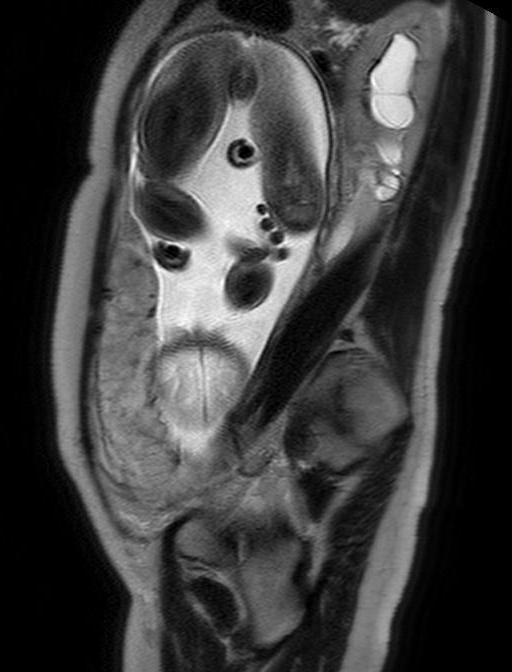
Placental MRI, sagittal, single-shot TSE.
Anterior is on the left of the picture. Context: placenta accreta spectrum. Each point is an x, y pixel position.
Fetal limb: (270, 96) and (182, 114).
Maternal kidney: (352, 132).
Amniotic fluid: (229, 197).
Paraspinal muscle: (413, 222) and (397, 291).
Iliopsoas muscle: (318, 388).
Placenta: (124, 490).